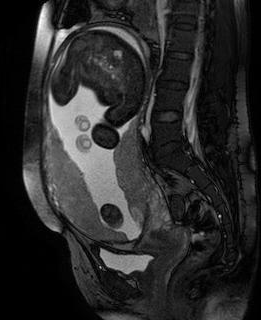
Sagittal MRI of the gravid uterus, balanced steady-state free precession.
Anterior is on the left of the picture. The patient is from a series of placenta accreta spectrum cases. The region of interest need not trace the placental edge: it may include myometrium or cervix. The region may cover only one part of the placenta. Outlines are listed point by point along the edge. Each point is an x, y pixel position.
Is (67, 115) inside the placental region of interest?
No.
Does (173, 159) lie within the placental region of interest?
No, it is outside.
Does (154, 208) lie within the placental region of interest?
Yes, it lies within the region.
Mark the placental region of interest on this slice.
Placental region of interest: outline 137,117 140,119 142,154 150,175 165,198 172,225 184,227 189,232 186,253 173,255 135,252 93,240 79,231 56,208 48,188 44,157 45,123 51,124 54,133 60,138 62,151 81,175 96,210 98,222 130,241 136,240 143,226 132,214 113,156 125,130.